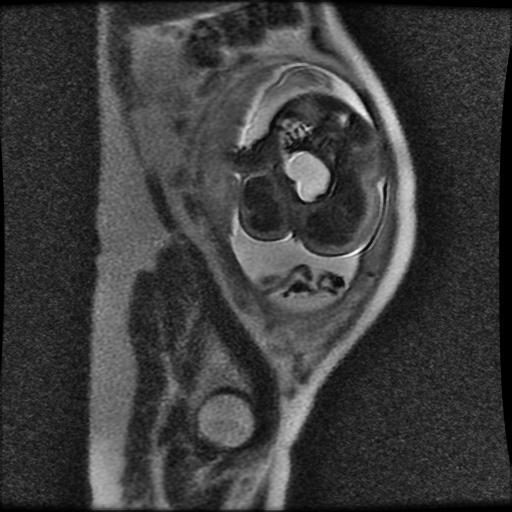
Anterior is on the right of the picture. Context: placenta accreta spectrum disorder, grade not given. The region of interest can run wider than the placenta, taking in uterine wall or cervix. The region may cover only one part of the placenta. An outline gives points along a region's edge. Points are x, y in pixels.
MRI of the pelvis in pregnancy, sagittal plane.
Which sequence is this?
Single-shot fast spin echo.
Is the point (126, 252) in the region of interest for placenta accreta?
No, it lies outside the region.
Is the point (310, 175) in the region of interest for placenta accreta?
No.
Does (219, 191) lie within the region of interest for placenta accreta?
Yes.
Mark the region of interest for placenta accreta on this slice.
Region of interest for placenta accreta: outline (283, 57) (248, 63) (219, 90) (198, 124) (191, 155) (198, 190) (232, 292) (236, 300) (258, 318) (273, 349) (288, 355) (306, 353) (333, 338) (358, 307) (380, 268) (393, 216) (388, 189) (381, 233) (364, 259) (356, 280) (336, 306) (300, 315) (285, 315) (272, 314) (259, 304) (230, 247) (231, 217) (238, 193) (227, 168) (232, 143) (254, 87).